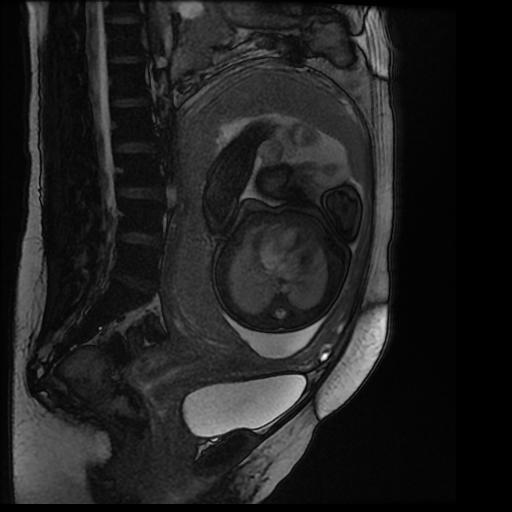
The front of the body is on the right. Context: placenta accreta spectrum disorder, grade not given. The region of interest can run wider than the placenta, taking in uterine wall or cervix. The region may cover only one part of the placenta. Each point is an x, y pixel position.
Sagittal MRI of the gravid uterus, balanced turbo field echo.
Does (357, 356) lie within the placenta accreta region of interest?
No, it lies outside the region.
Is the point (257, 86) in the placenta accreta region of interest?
Yes, it lies within the region.
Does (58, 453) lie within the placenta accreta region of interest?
No.